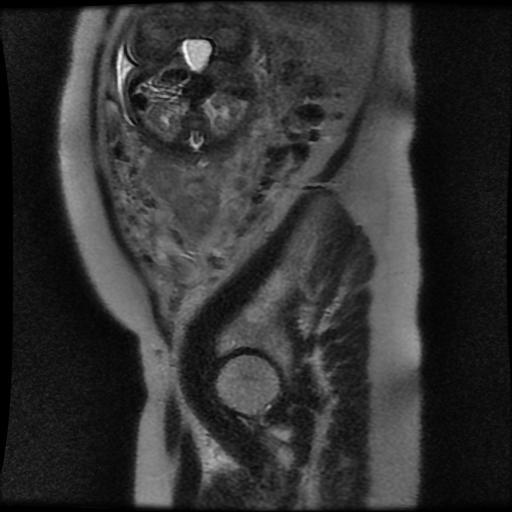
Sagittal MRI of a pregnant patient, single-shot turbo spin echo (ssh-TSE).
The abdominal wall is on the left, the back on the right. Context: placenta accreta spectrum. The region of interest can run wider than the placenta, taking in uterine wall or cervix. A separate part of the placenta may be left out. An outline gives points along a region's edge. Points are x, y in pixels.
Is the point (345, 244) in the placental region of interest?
No, it lies outside the region.
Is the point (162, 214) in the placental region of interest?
Yes.
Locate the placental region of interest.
Placental region of interest: outline 261,126 272,130 259,181 223,249 143,249 117,199 121,168 150,153 201,171 241,149.